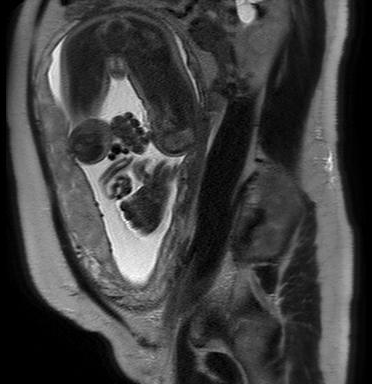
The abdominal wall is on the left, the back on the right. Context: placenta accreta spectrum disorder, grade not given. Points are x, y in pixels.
Placental MRI, sagittal, single-shot turbo spin echo (ssh-TSE).
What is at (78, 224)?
Placenta.
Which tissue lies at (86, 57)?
Fetal limb.
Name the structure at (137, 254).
Amniotic fluid.
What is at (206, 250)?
Iliopsoas muscle.
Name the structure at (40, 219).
Subcutaneous fat.